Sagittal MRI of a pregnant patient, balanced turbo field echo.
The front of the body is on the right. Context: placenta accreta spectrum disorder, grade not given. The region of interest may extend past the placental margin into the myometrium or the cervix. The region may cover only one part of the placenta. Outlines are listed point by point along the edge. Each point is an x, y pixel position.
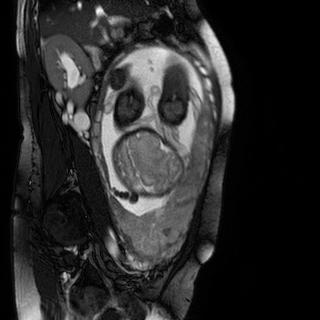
The region of interest for placenta accreta takes up about 5% of the picture's area. It is at most about 30% as thick as it is long.
Position of the region of interest for placenta accreta: outline (206, 99) (197, 123) (190, 168) (184, 185) (159, 210) (137, 217) (123, 209) (109, 194) (108, 196) (112, 215) (124, 244) (146, 260) (159, 262) (172, 257) (182, 246) (193, 220) (208, 172) (214, 138) (213, 115).